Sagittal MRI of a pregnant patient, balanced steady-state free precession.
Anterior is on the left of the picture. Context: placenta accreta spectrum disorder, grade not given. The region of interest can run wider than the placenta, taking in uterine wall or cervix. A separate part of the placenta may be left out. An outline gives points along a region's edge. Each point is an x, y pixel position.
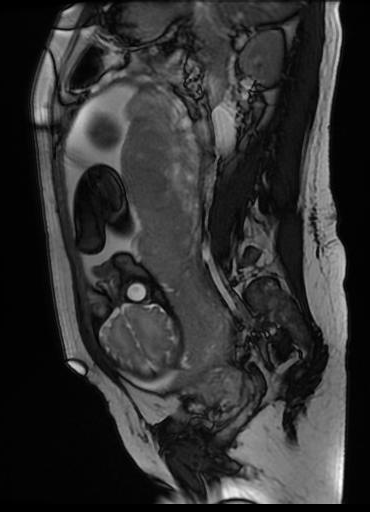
Placental region of interest: outline 146,85 164,85 182,96 198,141 204,275 227,303 236,329 238,380 227,399 162,390 185,364 183,338 167,287 141,256 141,222 121,156 127,106.
From top to bottom the region covers roughly 60% of the picture.